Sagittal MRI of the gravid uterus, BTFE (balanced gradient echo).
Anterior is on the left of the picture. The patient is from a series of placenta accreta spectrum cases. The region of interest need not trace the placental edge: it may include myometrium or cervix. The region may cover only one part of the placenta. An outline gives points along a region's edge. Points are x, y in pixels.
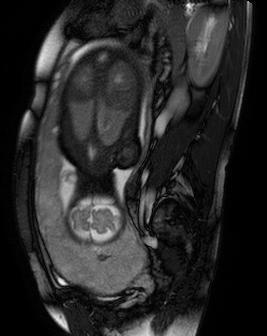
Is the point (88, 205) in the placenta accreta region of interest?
No.
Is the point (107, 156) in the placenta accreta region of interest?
No, it lies outside the region.
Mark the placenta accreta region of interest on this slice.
Placenta accreta region of interest: outline 67,62 55,90 53,134 59,157 57,190 63,220 78,245 105,247 113,245 124,235 130,213 137,240 146,247 146,269 150,278 142,285 115,296 96,295 63,277 54,268 37,229 33,195 35,151 48,92 57,69.